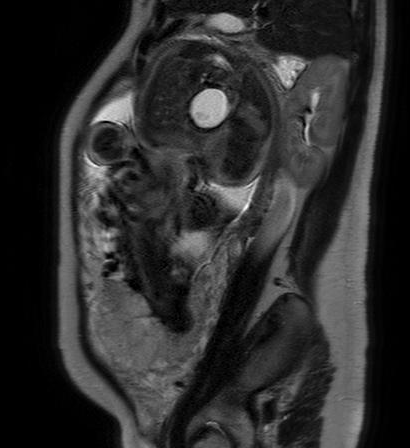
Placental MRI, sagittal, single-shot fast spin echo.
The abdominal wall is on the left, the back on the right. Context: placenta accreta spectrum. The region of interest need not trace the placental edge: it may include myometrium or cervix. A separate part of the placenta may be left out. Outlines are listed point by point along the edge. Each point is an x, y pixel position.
{"region of interest for placenta accreta": "outline (224, 247) (228, 269) (217, 318) (192, 366) (172, 381) (134, 378) (111, 368) (95, 350) (86, 319) (99, 287) (110, 279) (145, 303) (158, 331) (180, 338) (195, 319) (195, 281)"}
The region spans about 30% of the picture's height. It takes up about 5% of the picture's area.